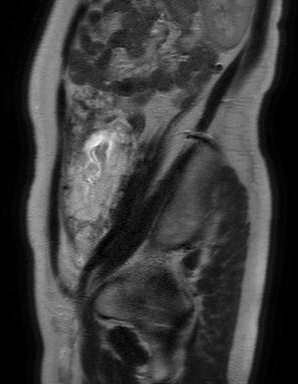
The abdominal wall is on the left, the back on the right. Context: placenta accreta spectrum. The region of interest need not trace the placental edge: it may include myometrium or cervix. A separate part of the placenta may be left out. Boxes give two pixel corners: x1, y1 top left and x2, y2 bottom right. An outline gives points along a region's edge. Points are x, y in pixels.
MRI of the pelvis in pregnancy, sagittal plane, single-shot turbo spin echo, slices from one side toward the other.
Image 1: placental region of interest, outline 119,127 134,133 133,158 111,219 92,247 83,251 73,243 63,224 61,176 65,157 71,143 80,133 83,134 83,152 95,165 91,181 100,173 118,142.
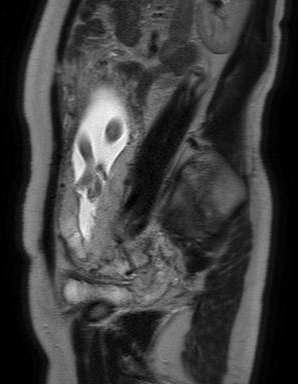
Image 2: region of interest, outline 67,143 72,168 71,188 76,197 75,226 83,242 89,242 92,237 97,203 115,158 129,144 137,143 120,206 120,232 116,253 114,259 101,271 84,271 70,259 62,247 58,212 61,166.
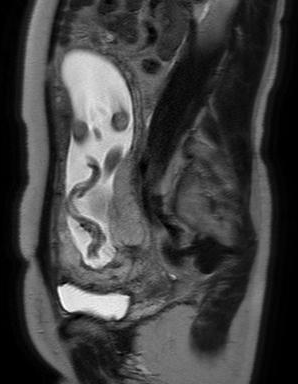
Image 3: region of interest, outline 132,154 137,155 142,208 158,263 170,274 170,289 165,296 134,304 131,295 125,292 96,293 66,282 57,285 52,279 49,239 56,196 77,259 92,273 103,271 114,259 114,244 109,234 109,208 114,184 121,163.
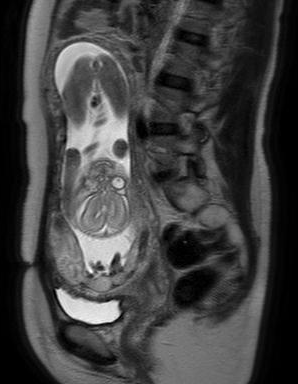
Image 4: region of interest, outline 139,167 143,187 155,214 161,260 168,269 169,286 164,297 141,307 118,296 104,299 72,296 52,277 43,251 44,229 54,200 78,245 85,274 112,276 127,266 133,248 135,230 130,213 130,193 133,172.
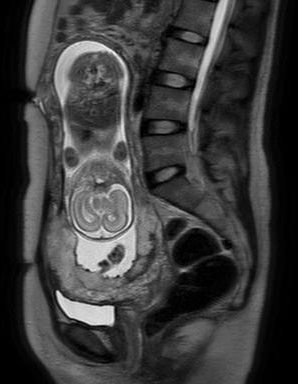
Image 5: region of interest, outline 133,171 139,171 156,213 169,258 169,284 155,299 136,307 71,297 50,272 46,257 45,236 53,173 62,217 75,239 73,253 77,266 105,279 120,279 127,276 137,253 138,213 132,188.
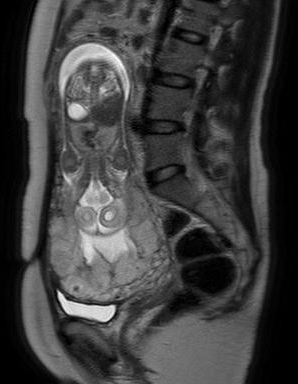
Image 6: region of interest, outline 58,176 68,186 80,253 88,263 93,247 110,262 121,253 135,253 129,236 128,179 138,180 171,260 170,286 157,304 127,308 115,302 89,303 59,287 48,262 48,213.
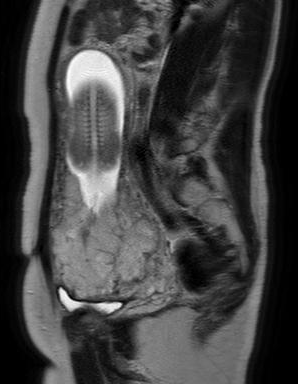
Image 7: region of interest, box x1=51 y1=171 x2=172 y2=302.
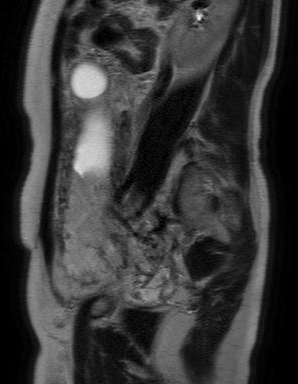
Image 8: region of interest, box x1=56 y1=169 x2=126 y2=283.
The region is largest on image 7.